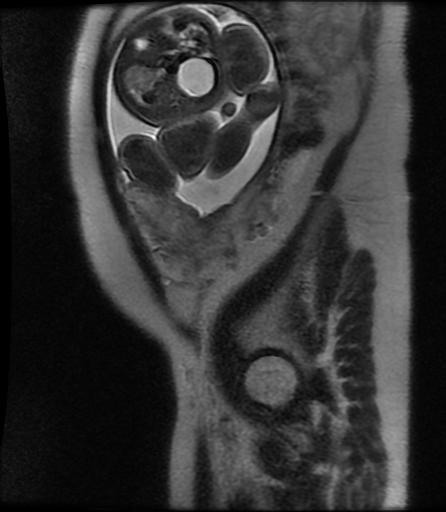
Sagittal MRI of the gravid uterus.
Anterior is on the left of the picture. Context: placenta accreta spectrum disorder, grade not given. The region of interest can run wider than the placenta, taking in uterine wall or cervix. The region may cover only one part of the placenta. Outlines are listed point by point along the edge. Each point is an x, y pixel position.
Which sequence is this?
Single-shot fast spin echo.
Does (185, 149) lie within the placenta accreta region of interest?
No, it lies outside the region.
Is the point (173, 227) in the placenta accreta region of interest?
Yes, it lies within the region.
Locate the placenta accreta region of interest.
Placenta accreta region of interest: outline 267,169 271,203 266,220 232,262 199,282 183,281 155,262 150,243 125,199 127,182 206,215 230,205.